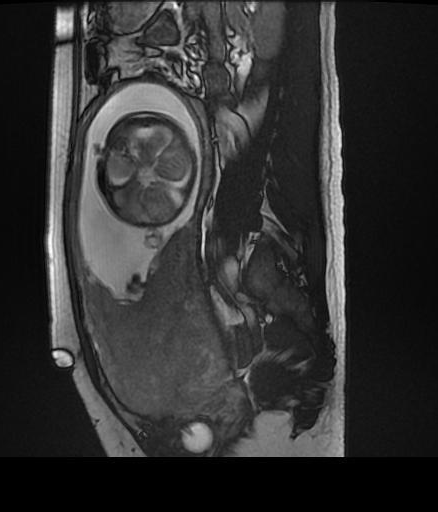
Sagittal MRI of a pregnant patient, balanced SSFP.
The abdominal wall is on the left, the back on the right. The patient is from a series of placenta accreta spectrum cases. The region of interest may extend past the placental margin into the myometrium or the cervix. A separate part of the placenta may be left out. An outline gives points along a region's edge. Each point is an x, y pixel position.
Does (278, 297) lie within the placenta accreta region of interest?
No, it lies outside the region.
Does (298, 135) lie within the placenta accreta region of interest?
No, it is outside.
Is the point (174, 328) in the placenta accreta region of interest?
Yes, it lies within the region.
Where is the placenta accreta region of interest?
Placenta accreta region of interest: outline (197, 216) (199, 259) (243, 404) (225, 422) (142, 417) (123, 408) (105, 379) (76, 284) (77, 257) (105, 292) (136, 302) (145, 294) (155, 256).